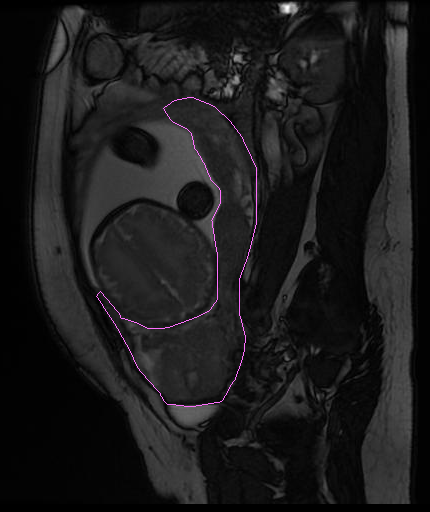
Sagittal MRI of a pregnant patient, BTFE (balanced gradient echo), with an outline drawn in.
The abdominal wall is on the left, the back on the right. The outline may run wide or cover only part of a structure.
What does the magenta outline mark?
The placenta accreta region of interest. It fills about 7% of the picture.